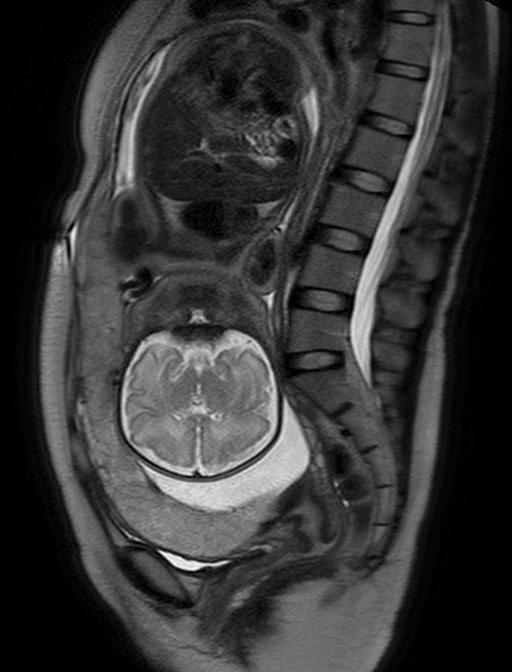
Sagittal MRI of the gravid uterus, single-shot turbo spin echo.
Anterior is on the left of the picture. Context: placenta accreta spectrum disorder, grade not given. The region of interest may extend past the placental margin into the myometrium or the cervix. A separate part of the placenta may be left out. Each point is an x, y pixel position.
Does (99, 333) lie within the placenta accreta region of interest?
Yes, it lies within the region.
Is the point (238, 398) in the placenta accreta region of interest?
No, it is outside.